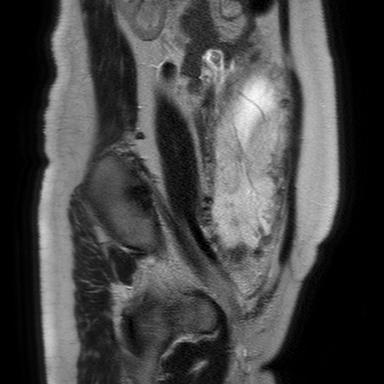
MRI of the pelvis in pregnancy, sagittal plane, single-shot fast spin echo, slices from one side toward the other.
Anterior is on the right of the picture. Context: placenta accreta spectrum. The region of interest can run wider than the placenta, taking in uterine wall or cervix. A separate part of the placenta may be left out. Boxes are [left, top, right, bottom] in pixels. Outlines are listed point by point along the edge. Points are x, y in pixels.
Image 1: placental region of interest, box [203, 87, 289, 257].
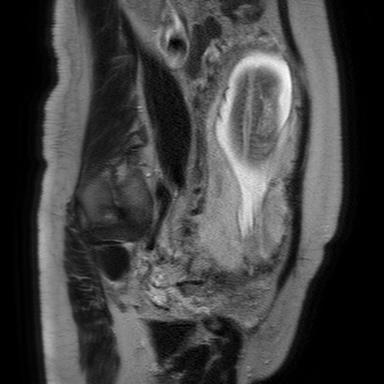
Image 2: region of interest, outline 219,83 203,89 199,101 196,169 176,206 172,243 186,270 202,284 237,286 271,272 279,259 287,235 297,112 296,104 282,133 262,222 243,239 235,212 241,200 238,186 211,134.
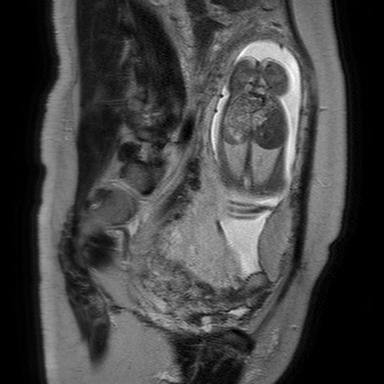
Image 3: region of interest, outline 202,134 171,214 139,274 142,299 152,309 185,319 229,311 243,302 254,306 282,275 296,227 296,197 290,192 263,227 258,252 263,271 240,287 237,256 217,223 223,210 222,188.
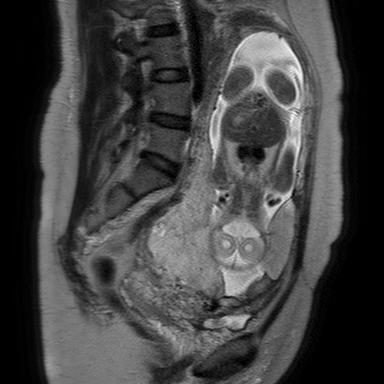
Image 4: region of interest, outline 204,125 188,151 180,202 155,217 141,231 141,261 125,280 125,289 133,301 168,321 198,322 206,316 249,312 261,306 280,278 290,253 296,207 291,197 277,210 271,224 271,243 263,257 266,272 249,287 241,301 236,296 225,295 223,279 207,246 216,196 208,183 211,155.
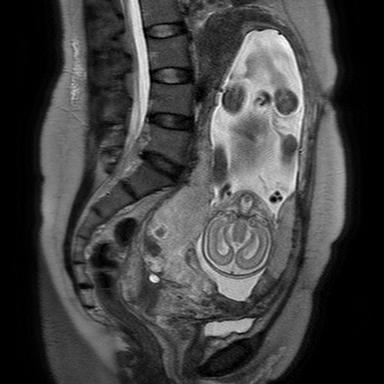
Image 5: region of interest, outline 203,130 180,181 154,205 133,238 123,263 121,288 127,303 140,312 197,319 258,316 281,291 299,248 297,193 279,211 281,224 271,263 248,301 219,294 195,261 196,239 212,196 209,136.
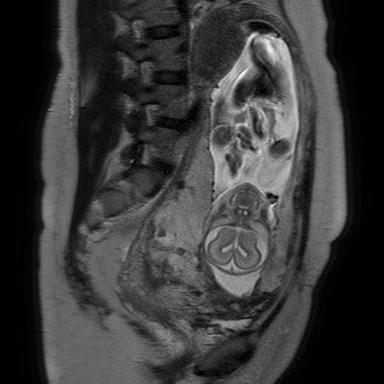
Image 6: region of interest, outline 201,121 180,167 146,218 119,280 119,292 130,308 158,316 252,315 273,299 290,262 301,187 300,158 282,201 274,244 261,280 251,295 236,298 217,284 202,255 201,232 210,208 212,159 206,127.
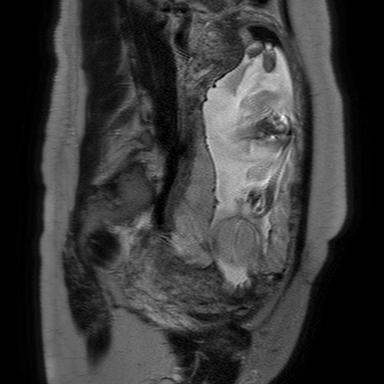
Image 7: region of interest, outline 198,112 187,116 163,230 145,234 131,261 127,286 139,301 162,309 241,319 271,291 286,262 298,194 297,150 290,156 275,210 269,213 273,229 267,252 250,269 256,278 251,286 235,288 219,270 206,240 214,180.
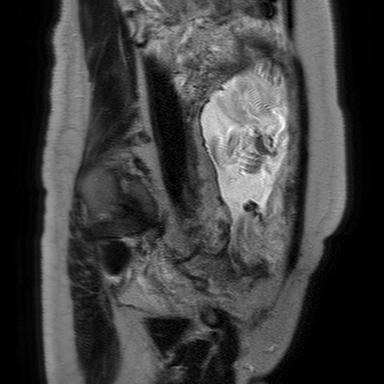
Image 8: region of interest, outline 196,112 189,136 188,205 170,234 172,254 210,294 237,297 271,278 287,248 294,209 293,144 272,183 267,215 262,219 241,214 230,233 228,211.
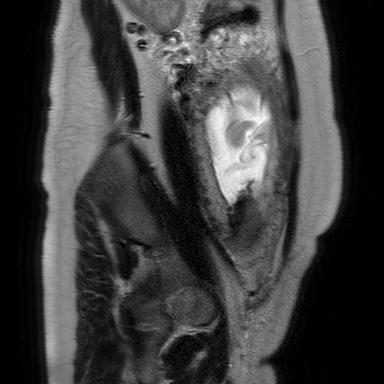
Image 9: region of interest, outline 202,111 196,118 196,167 206,195 209,218 233,255 246,267 265,258 282,227 291,137 281,122 274,122 259,198 245,195 231,206 215,182.